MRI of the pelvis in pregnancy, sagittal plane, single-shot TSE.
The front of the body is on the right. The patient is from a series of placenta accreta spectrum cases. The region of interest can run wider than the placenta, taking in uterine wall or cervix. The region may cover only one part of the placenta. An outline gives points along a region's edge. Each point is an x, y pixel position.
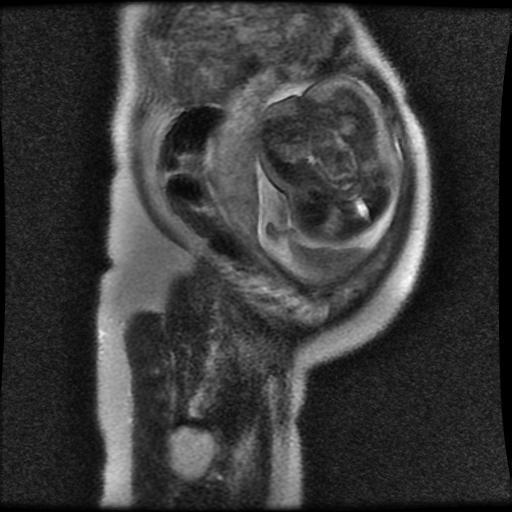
Placental region of interest: outline (272, 68) (238, 90) (212, 135) (206, 160) (223, 219) (241, 239) (254, 235) (257, 205) (252, 129) (270, 88).
Measurements: The region is at most about 25% as thick as it is long. From top to bottom the region covers roughly 35% of the picture.